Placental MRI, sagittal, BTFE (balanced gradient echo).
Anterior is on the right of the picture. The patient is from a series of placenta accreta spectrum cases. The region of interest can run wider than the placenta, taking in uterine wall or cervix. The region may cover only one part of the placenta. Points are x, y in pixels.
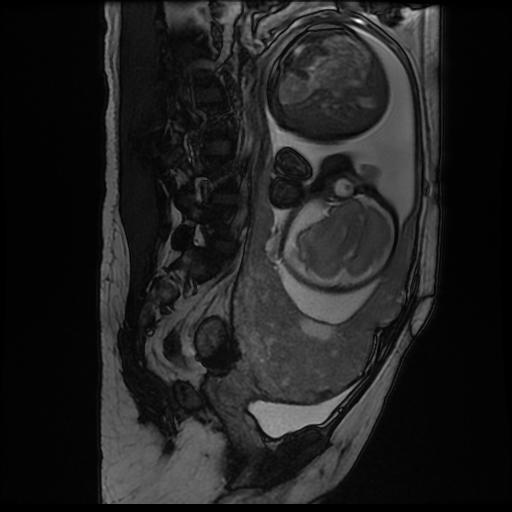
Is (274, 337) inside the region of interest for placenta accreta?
Yes, it is inside.
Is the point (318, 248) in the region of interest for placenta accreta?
No, it lies outside the region.